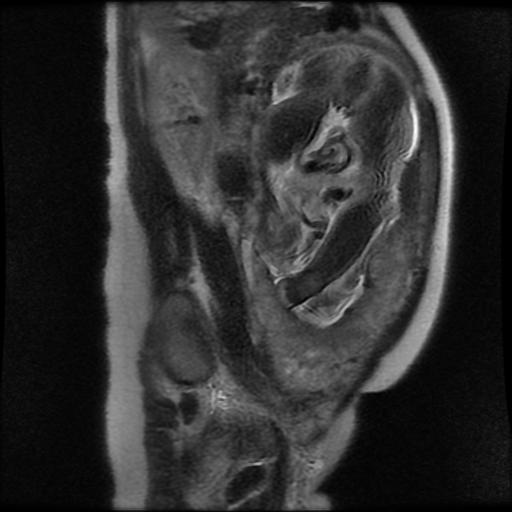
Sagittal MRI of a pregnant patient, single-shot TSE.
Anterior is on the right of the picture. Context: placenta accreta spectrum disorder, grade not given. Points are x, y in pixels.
Position of the maternal bowel: (235, 34) and (235, 177).
Position of the maternal kidney: (205, 141).
Position of the fetal limb: (353, 232).
Position of the iliopsoas muscle: (215, 249).
Position of the placenta: (342, 332).
Position of the subcutaneous fat: (124, 410).
Position of the gluteal muscle: (171, 472).